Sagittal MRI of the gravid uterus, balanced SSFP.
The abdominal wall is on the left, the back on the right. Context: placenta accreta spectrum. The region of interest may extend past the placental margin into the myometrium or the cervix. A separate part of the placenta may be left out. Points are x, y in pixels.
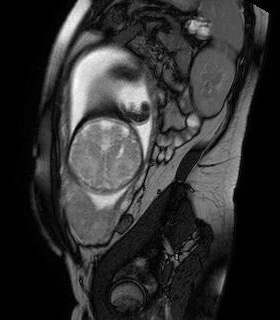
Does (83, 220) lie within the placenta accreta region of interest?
Yes.
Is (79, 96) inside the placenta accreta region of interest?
No, it is outside.
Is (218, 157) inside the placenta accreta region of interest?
No, it is outside.